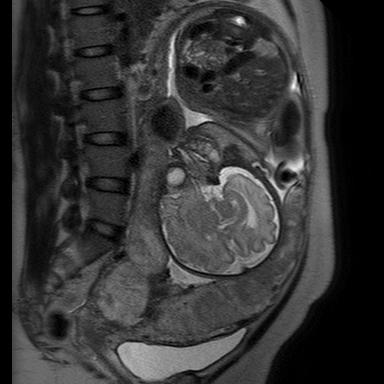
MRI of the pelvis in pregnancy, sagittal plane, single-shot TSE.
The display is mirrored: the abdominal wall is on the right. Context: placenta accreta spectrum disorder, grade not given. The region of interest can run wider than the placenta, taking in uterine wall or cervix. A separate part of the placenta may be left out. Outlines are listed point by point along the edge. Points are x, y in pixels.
The region of interest for placenta accreta takes up about 12% of the picture's area. From top to bottom the region covers roughly 60% of the picture.
Position of the region of interest for placenta accreta: outline 138,128 144,150 125,225 126,242 103,266 89,301 74,314 77,343 90,349 107,350 133,339 191,344 236,330 276,300 302,240 303,176 286,194 283,244 268,263 245,278 208,282 196,289 167,282 165,250 154,220 163,153.